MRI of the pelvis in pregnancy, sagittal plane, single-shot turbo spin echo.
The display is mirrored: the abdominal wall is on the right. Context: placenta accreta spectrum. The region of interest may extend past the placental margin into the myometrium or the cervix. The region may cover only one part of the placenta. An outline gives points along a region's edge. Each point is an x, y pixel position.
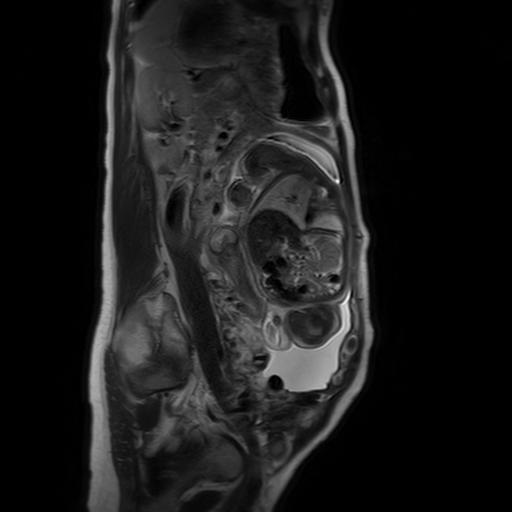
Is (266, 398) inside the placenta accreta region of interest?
Yes, it lies within the region.
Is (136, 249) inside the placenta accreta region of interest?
No, it lies outside the region.
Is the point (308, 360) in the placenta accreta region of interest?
No, it is outside.
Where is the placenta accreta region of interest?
Placenta accreta region of interest: outline 210,282 232,367 232,386 258,422 275,465 288,456 300,433 317,417 331,386 304,394 289,393 265,375 265,349 256,323 239,302.